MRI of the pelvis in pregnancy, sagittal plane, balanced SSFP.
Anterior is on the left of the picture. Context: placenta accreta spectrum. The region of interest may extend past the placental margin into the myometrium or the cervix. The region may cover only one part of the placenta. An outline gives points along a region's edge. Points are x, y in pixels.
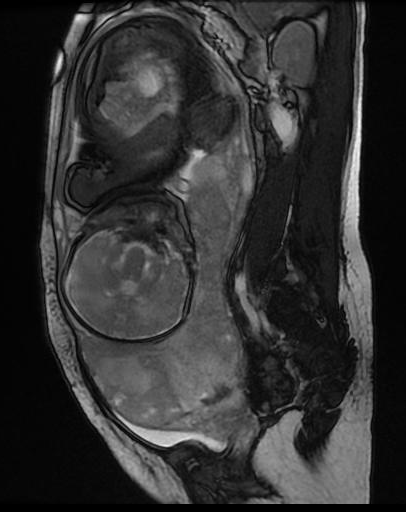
Placenta accreta region of interest: outline 238,129 249,145 249,186 223,271 223,301 255,424 223,443 198,431 129,422 88,372 79,342 84,336 163,345 189,318 202,265 188,190 197,161.
The region is at most about 30% as thick as it is long. It takes up about 10% of the picture's area.